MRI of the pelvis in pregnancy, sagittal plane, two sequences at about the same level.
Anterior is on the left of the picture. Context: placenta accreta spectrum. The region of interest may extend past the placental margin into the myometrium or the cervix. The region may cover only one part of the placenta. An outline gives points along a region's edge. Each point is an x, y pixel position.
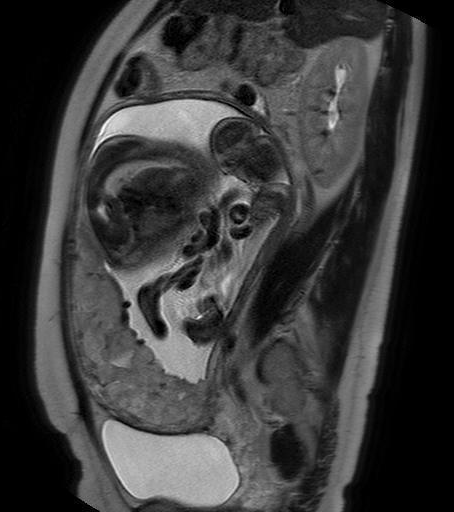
Image 1, single-shot turbo spin echo: placental region of interest, outline 83,221 123,297 135,338 161,373 191,383 213,378 207,423 189,432 141,428 106,410 82,380 72,346 67,249 71,230.
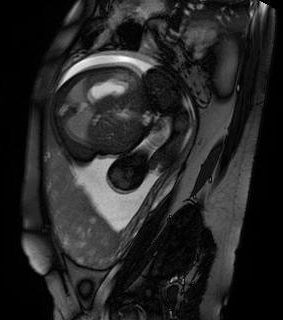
Image 2, balanced steady-state free precession: region of interest, outline 49,128 70,172 72,187 84,191 91,209 106,226 119,233 130,221 137,221 132,239 109,266 99,269 77,263 54,232 45,201 44,157.